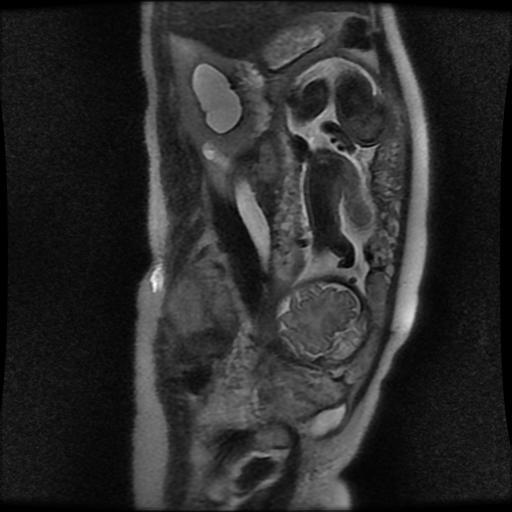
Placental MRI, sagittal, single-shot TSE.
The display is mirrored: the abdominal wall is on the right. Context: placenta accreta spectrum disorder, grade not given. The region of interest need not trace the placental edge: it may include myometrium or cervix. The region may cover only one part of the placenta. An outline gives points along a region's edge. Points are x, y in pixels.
Measurements: The placental region of interest spans about 35% of the picture's height. It fills about 3% of the picture.
Placental region of interest: outline 381,238 369,278 373,328 363,350 338,369 305,370 285,362 272,327 282,284 276,272 255,333 256,389 265,405 296,415 323,412 337,406 363,375 381,336 390,284 389,256.